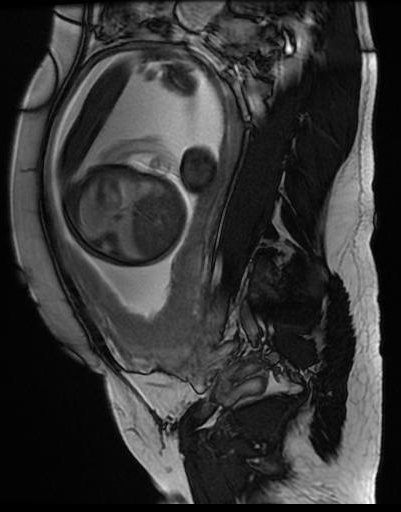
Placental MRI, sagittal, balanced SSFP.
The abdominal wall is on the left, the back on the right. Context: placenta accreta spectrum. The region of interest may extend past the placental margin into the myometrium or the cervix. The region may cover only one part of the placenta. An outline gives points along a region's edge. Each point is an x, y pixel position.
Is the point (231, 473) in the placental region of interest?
No, it is outside.
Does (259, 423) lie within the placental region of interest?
No, it lies outside the region.
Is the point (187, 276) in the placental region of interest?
Yes.
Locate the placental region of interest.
Placental region of interest: outline 233,95 241,116 242,140 210,252 195,339 179,370 134,373 121,365 103,341 56,240 61,234 77,247 124,310 154,317 168,291 169,268 180,253 195,207 215,177.